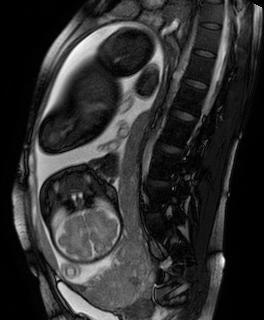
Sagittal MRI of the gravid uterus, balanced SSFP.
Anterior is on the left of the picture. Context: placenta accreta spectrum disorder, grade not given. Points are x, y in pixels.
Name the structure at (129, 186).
Placenta.
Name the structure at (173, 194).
Maternal vertebral body.
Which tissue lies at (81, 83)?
Fetal trunk.
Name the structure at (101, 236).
Fetal brain.
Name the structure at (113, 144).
Umbilical cord.